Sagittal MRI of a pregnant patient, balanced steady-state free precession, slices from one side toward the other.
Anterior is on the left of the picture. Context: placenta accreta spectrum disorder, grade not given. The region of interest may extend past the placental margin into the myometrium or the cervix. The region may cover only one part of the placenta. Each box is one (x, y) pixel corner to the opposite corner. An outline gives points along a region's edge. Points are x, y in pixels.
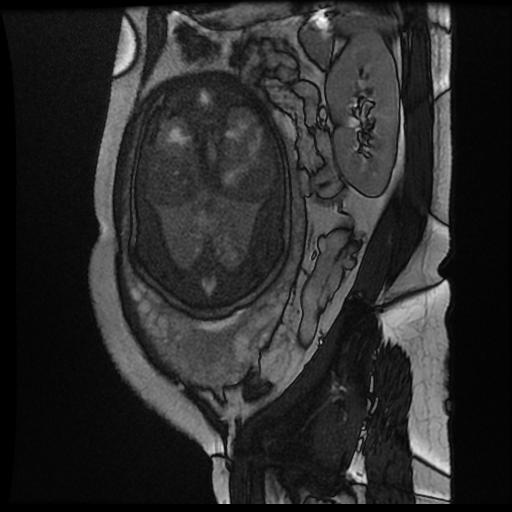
Image 1: placental region of interest, box (153, 312) to (255, 386).
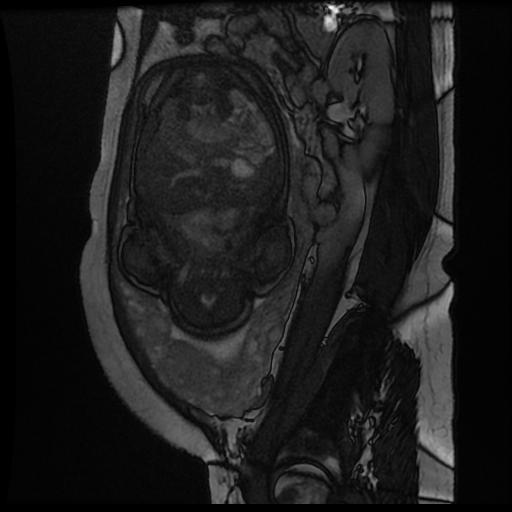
Image 2: region of interest, outline 301,270 262,390 240,416 211,412 173,389 154,371 123,287 150,298 166,315 167,336 201,349 224,365 241,356 261,302 274,298 290,276.
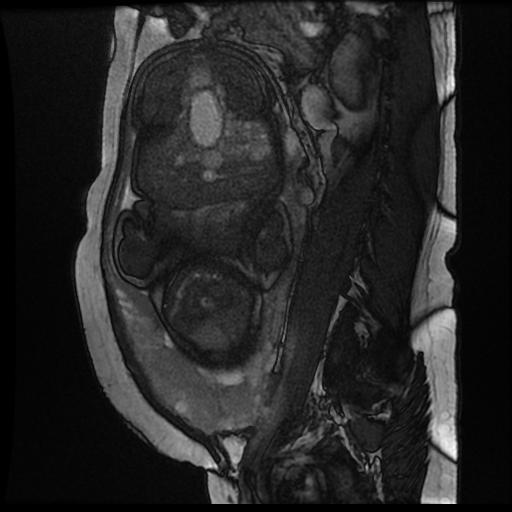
Image 3: region of interest, outline 107,272 140,295 154,312 166,342 191,363 201,379 234,386 271,367 267,396 255,419 246,425 200,429 161,404 135,357.
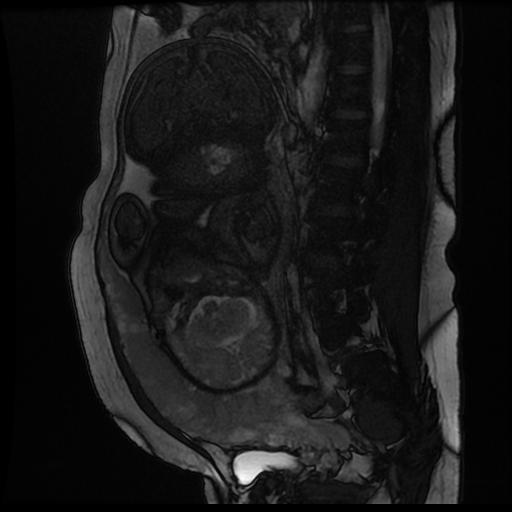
Image 4: region of interest, outline 102,246 134,287 155,346 190,384 223,395 253,391 285,349 299,415 292,434 270,442 216,443 176,427 149,400 124,353 97,263.
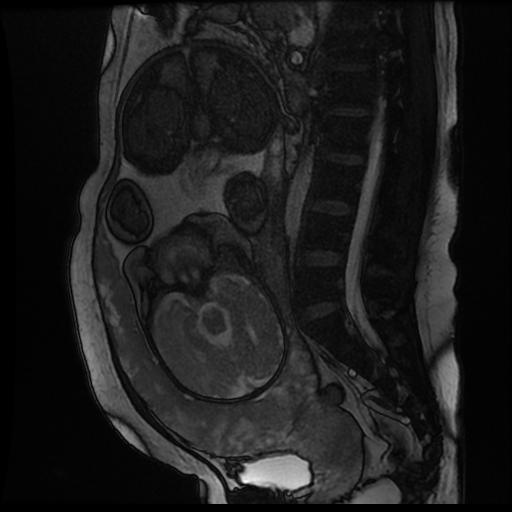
Image 5: region of interest, outline 281,209 288,303 308,353 315,389 351,418 357,432 357,463 346,469 330,471 314,466 294,451 244,459 212,454 188,444 124,376 101,305 96,244 103,231 125,276 132,314 168,381 191,399 206,404 257,401 280,385 290,364 290,324 272,277 269,254 271,226.
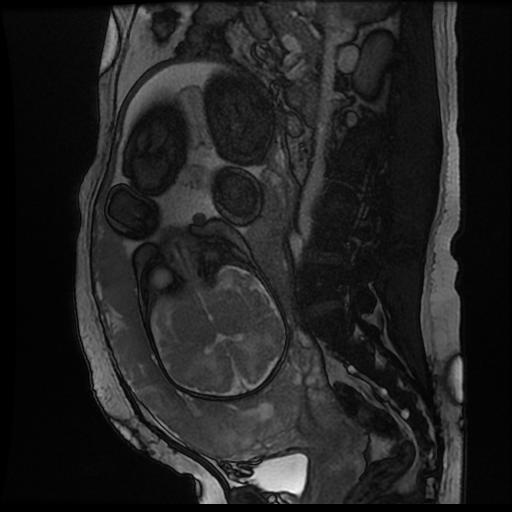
Image 6: region of interest, outline 269,167 292,192 293,324 312,338 334,397 364,435 350,458 308,451 228,460 202,455 175,438 125,385 101,324 94,289 95,210 127,254 145,335 164,376 207,401 248,405 263,398 288,371 291,351 289,320 249,231 267,197.
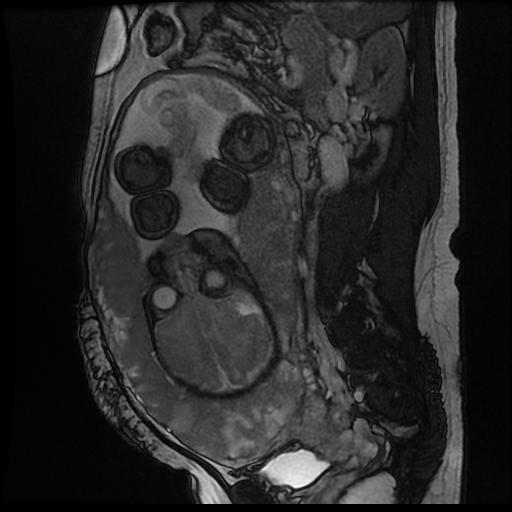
Image 7: region of interest, outline 285,162 294,194 303,336 346,443 339,455 295,443 246,463 212,462 158,423 124,384 93,290 100,207 107,198 137,247 147,275 142,297 148,343 165,373 199,397 238,398 270,375 283,352 272,307 248,267 241,224 256,171.
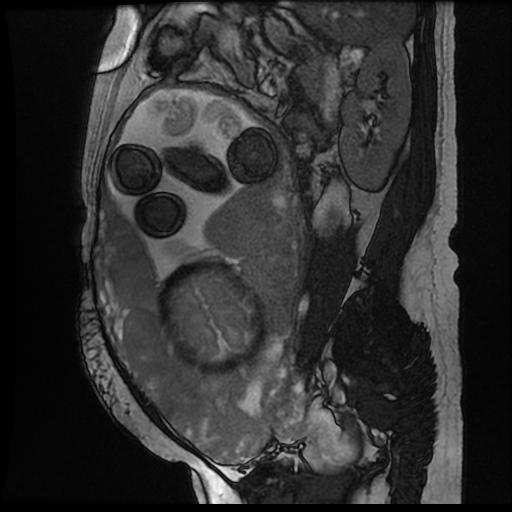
Image 8: region of interest, outline 287,151 307,232 290,350 294,370 316,403 317,421 311,441 272,436 247,460 220,464 146,396 104,328 96,294 101,196 104,185 148,252 158,325 175,357 194,373 222,373 257,353 268,320 240,257 203,229 225,201 274,176.
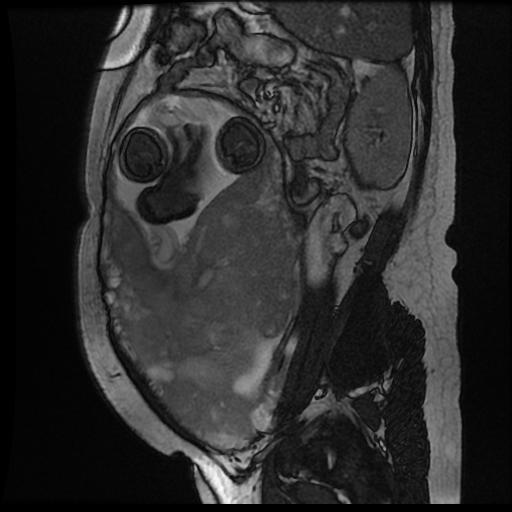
Image 9: region of interest, box (100, 146) to (303, 452).
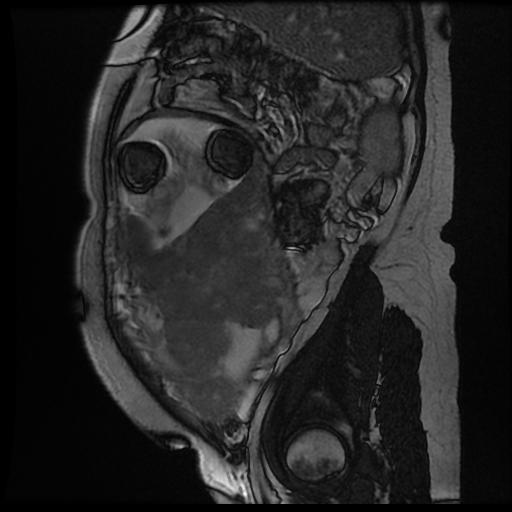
Image 10: region of interest, box (107, 158) to (303, 419).
The region is largest on image 9.